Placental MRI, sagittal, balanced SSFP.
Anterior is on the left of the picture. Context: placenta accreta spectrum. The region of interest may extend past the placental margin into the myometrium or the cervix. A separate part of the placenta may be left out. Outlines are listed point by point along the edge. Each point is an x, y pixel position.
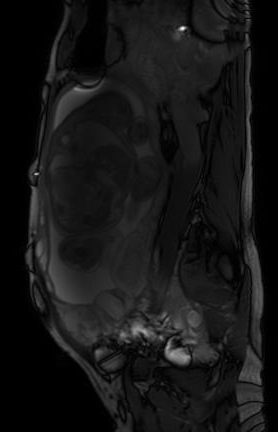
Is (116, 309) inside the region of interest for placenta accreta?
Yes, it is inside.
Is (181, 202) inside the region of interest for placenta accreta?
No, it lies outside the region.
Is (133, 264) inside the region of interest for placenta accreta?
Yes, it lies within the region.
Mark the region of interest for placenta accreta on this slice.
Region of interest for placenta accreta: outline 144,225 157,226 149,276 149,307 130,315 113,334 82,345 64,328 50,299 83,306 92,304 101,293 115,290 110,275 114,260 125,239.